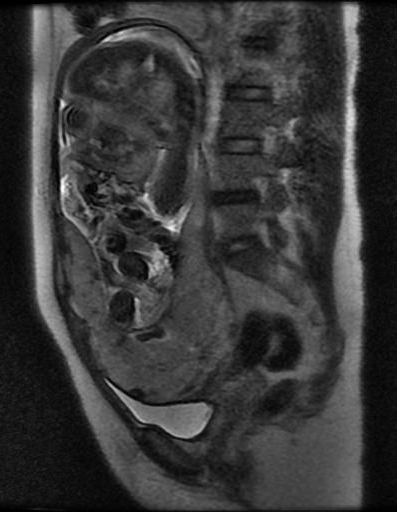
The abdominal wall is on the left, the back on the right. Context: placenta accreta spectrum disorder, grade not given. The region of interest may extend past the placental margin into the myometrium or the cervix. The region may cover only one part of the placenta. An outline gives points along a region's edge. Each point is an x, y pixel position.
Sagittal MRI of the gravid uterus, single-shot fast spin echo.
The region of interest for placenta accreta spans about 50% of the picture's height. It fills about 10% of the picture.
Region of interest for placenta accreta: outline 201,153 211,232 236,329 232,360 265,382 261,399 240,413 200,401 133,399 97,364 65,291 61,215 89,245 92,276 115,321 132,330 157,324 171,301 173,261 197,195.